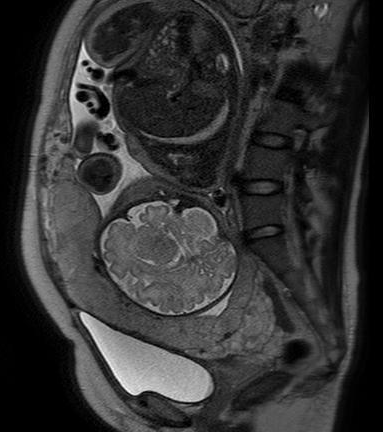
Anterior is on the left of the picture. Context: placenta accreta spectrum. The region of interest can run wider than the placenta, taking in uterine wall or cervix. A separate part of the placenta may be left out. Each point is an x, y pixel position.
Sagittal MRI of the gravid uterus, single-shot turbo spin echo (ssh-TSE).
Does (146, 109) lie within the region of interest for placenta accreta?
No, it is outside.
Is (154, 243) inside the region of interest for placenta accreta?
No.
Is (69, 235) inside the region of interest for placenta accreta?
Yes.